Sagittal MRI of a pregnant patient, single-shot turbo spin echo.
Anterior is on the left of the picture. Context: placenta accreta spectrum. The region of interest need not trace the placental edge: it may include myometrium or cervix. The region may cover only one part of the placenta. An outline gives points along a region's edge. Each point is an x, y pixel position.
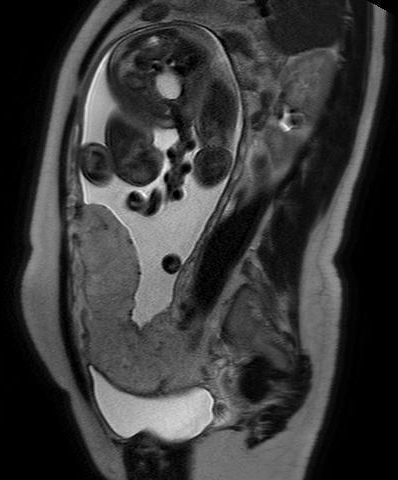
Position of the region of interest for placenta accreta: outline 81,204 107,207 129,233 138,267 130,319 138,330 168,312 192,345 192,378 183,389 150,395 125,391 78,351 69,256 70,226.
The region is at most about 30% as thick as it is long. From top to bottom the region covers roughly 40% of the picture.